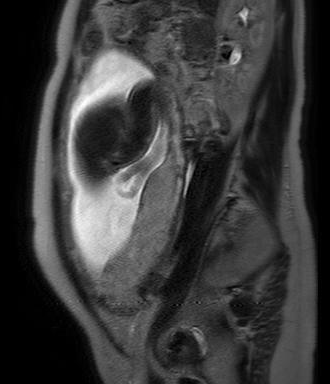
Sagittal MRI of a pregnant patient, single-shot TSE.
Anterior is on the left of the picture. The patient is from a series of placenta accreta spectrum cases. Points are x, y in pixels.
Position of the amniotic fluid: (113, 74) and (100, 224).
Position of the paraspinal muscle: (272, 127).
Position of the iliopsoas muscle: (211, 166) and (174, 289).
Position of the placenta: (121, 266).